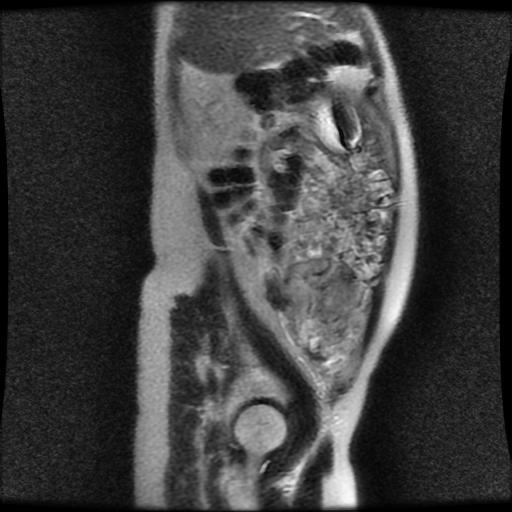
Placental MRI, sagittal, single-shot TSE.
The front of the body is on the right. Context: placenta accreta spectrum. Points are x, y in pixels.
Maternal bowel: (261, 89) and (284, 185).
Maternal liver: (217, 123).
Subcutaneous fat: (179, 235).
Placenta: (343, 282).
Gluteal muscle: (195, 316).
Iliopsoas muscle: (261, 340).